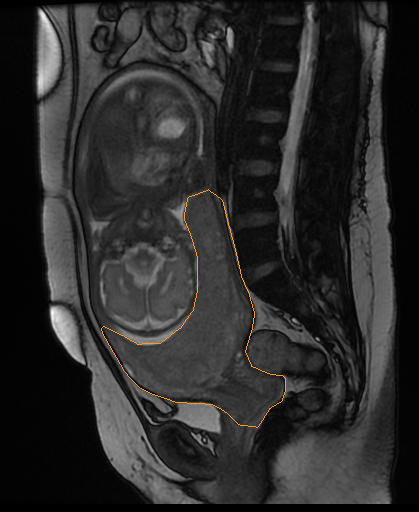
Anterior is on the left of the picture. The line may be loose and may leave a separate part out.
MRI of the pelvis in pregnancy, sagittal plane, balanced steady-state free precession, with an outline drawn in.
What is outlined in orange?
The region of interest for placenta accreta. It takes up about 7% of the picture's area.